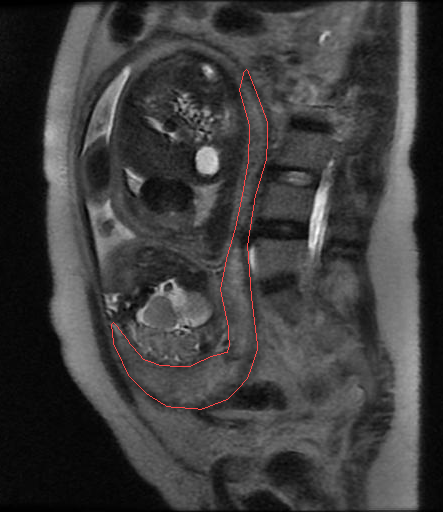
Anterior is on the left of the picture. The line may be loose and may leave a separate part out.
Sagittal MRI of the gravid uterus, single-shot turbo spin echo (ssh-TSE), with an outline drawn in.
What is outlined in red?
The placental region of interest. It fills about 4% of the picture.